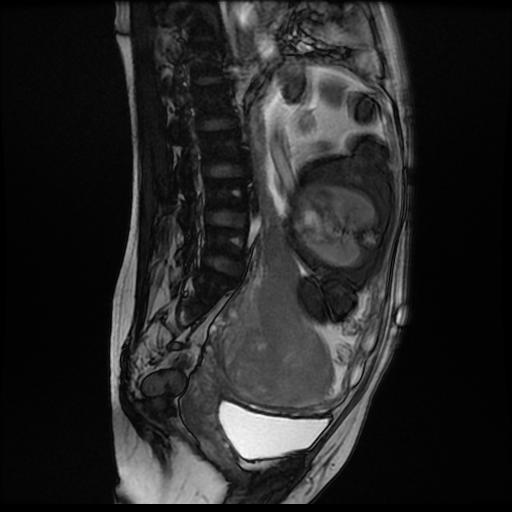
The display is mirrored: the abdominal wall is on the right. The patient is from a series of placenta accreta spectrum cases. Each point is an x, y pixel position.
Placental MRI, sagittal, balanced SSFP.
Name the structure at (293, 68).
Fetal limb.
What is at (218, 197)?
Maternal vertebral body.
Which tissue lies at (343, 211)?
Fetal brain.
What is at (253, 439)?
Maternal bladder.
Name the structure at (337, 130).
Amniotic fluid.